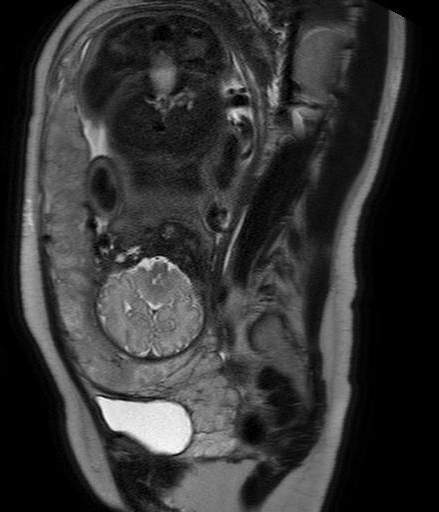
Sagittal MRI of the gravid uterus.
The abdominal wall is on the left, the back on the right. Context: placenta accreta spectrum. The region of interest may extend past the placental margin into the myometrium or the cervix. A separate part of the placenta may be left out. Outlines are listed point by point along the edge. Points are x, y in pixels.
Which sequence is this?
Single-shot turbo spin echo (ssh-TSE).
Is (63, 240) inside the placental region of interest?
Yes.
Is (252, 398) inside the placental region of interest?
No, it lies outside the region.
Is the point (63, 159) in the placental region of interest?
Yes, it lies within the region.
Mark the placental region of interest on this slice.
Placental region of interest: outline (66, 87) (88, 145) (81, 188) (95, 272) (93, 321) (114, 352) (132, 361) (170, 360) (197, 348) (189, 373) (171, 392) (141, 397) (101, 387) (68, 354) (55, 320) (45, 268) (41, 151) (49, 103).